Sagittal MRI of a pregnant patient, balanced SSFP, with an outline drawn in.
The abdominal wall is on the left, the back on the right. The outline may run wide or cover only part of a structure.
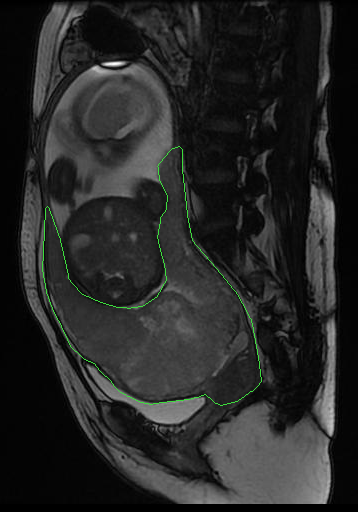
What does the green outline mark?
The placenta accreta region of interest. From top to bottom the region covers roughly 50% of the picture.